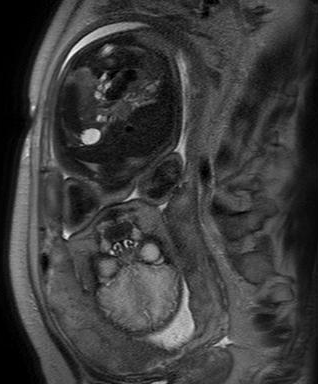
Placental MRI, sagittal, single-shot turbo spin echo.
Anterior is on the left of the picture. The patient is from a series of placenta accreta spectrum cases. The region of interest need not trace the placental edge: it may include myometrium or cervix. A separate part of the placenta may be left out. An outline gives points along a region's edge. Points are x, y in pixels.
The placental region of interest takes up about 10% of the picture's area.
Placental region of interest: outline 193,177 196,208 206,248 224,284 228,317 225,333 171,375 155,379 101,376 81,360 56,327 48,293 50,258 56,242 58,238 65,242 80,286 91,306 107,323 161,352 175,354 187,344 196,329 167,209 181,183.